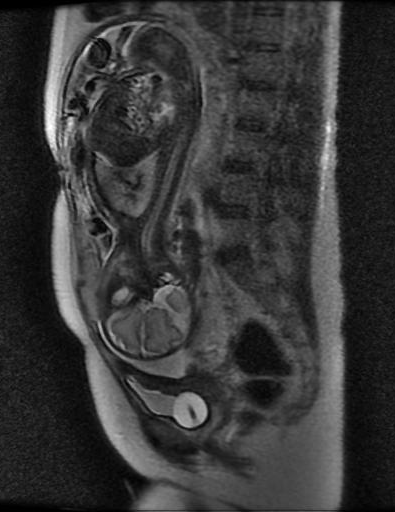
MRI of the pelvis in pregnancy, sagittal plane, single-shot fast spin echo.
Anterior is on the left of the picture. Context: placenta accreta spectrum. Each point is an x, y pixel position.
Position of the fetal trunk: (125, 152).
Position of the maternal vertebral body: (236, 188).
Position of the cervix: (213, 381).
Position of the maternal bladder: (180, 409).
Position of the subcutaneous fat: (312, 474).